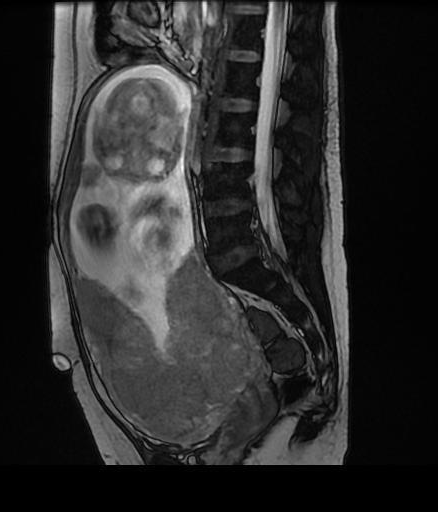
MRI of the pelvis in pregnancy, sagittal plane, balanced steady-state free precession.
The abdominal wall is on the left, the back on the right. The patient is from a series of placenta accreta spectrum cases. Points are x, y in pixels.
{"maternal vertebral body": "(240, 78) and (234, 230)", "fetal brain": "(130, 133)", "amniotic fluid": "(93, 173), (184, 239) and (120, 270)", "rectum or sigmoid colon": "(296, 352)", "placenta": "(166, 391)"}